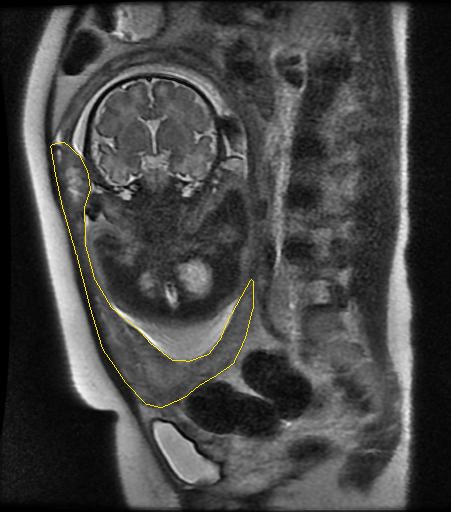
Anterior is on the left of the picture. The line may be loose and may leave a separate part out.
MRI of the pelvis in pregnancy, sagittal plane, single-shot turbo spin echo, with an outline drawn in.
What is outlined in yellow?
The region of interest for placenta accreta. It takes up about 4% of the picture's area. It spans about 50% of the picture's height.